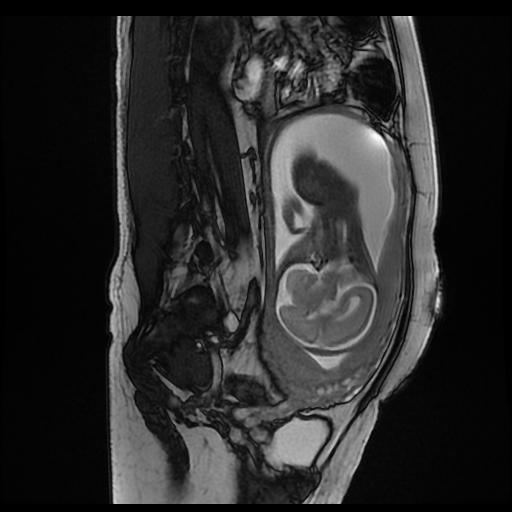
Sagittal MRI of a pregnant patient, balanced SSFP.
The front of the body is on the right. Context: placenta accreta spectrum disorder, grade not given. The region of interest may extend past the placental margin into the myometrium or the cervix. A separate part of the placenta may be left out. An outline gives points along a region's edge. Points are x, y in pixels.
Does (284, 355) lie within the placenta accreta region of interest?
Yes.
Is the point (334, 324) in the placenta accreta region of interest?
No, it lies outside the region.
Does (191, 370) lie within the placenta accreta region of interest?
No.
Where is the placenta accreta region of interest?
Placenta accreta region of interest: outline 394,229 381,253 376,315 362,345 338,368 320,369 285,334 266,298 262,322 269,362 279,382 295,398 319,407 343,403 365,386 378,365 395,327 401,292 402,243.